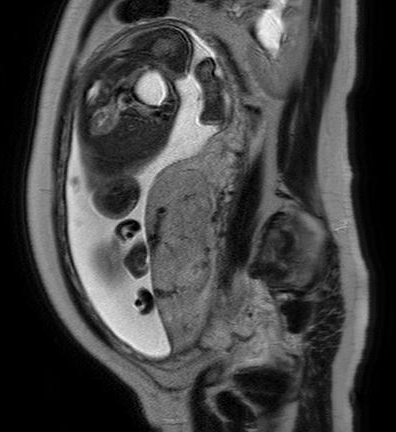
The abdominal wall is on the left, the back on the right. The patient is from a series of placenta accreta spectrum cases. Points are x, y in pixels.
Placental MRI, sagittal, single-shot fast spin echo.
Position of the maternal kidney: (272, 77).
Position of the amniotic fluid: (189, 134) and (111, 259).
Position of the fetal trunk: (114, 152).
Position of the placenta: (186, 311).
Position of the gluteal muscle: (327, 322) and (316, 371).